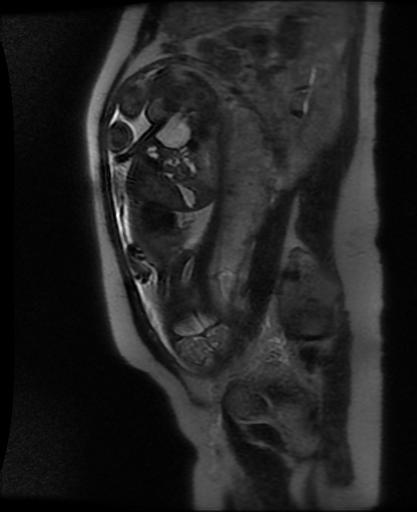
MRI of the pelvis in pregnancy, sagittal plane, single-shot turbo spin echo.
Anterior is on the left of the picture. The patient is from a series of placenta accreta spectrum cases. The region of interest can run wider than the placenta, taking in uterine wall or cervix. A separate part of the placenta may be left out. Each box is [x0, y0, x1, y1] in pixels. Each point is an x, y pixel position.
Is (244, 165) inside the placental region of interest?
Yes, it lies within the region.
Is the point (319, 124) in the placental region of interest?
No, it lies outside the region.
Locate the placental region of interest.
Placental region of interest: box [217, 97, 265, 310].